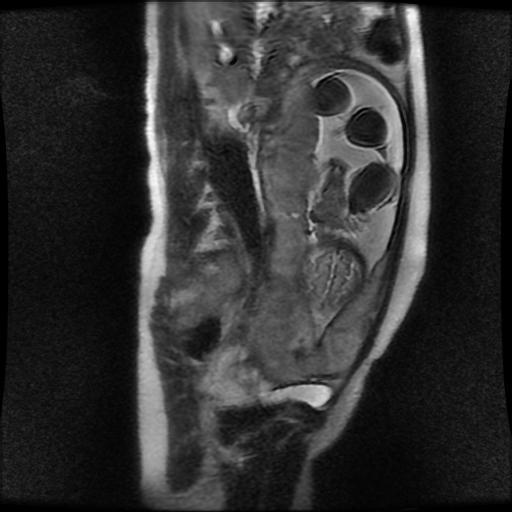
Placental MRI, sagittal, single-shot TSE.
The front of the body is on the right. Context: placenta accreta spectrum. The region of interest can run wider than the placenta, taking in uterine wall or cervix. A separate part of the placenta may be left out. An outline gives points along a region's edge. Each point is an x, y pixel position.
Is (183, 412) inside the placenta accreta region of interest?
No, it is outside.
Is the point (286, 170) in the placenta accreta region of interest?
Yes, it lies within the region.
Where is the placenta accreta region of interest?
Placenta accreta region of interest: outline (297, 69) (275, 102) (260, 142) (259, 177) (268, 206) (269, 239) (246, 347) (265, 380) (273, 385) (349, 368) (374, 337) (390, 270) (390, 253) (373, 270) (361, 297) (330, 324) (318, 346) (304, 298) (294, 283) (306, 240) (302, 199) (314, 178) (311, 154) (316, 140) (315, 118) (305, 106) (307, 83).